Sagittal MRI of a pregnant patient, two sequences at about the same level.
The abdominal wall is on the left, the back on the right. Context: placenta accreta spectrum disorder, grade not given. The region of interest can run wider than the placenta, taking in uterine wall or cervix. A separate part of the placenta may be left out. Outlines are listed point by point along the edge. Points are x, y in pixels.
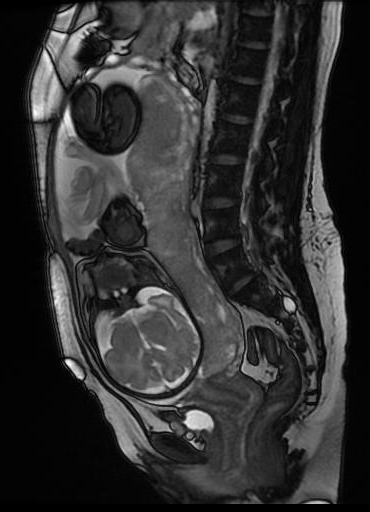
Image 1, BTFE (balanced gradient echo): placenta accreta region of interest, outline (158, 73) (192, 90) (202, 108) (193, 222) (218, 288) (242, 320) (238, 370) (262, 390) (252, 412) (180, 400) (198, 383) (208, 353) (203, 325) (191, 294) (150, 242) (141, 189) (128, 164) (143, 114) (143, 78).
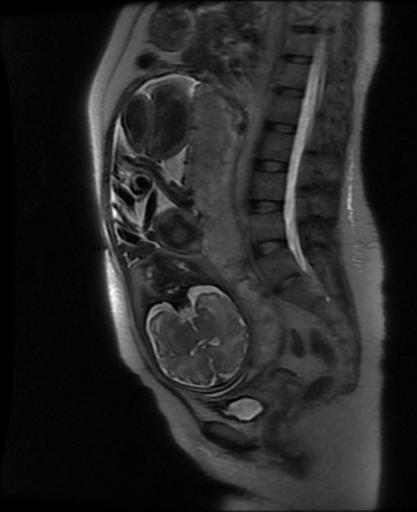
Image 2, single-shot TSE: region of interest, outline (203, 82) (246, 111) (247, 133) (235, 160) (234, 196) (240, 229) (279, 319) (278, 352) (269, 364) (301, 378) (294, 396) (276, 406) (244, 390) (255, 348) (250, 314) (233, 283) (208, 253) (204, 224) (188, 182) (191, 125).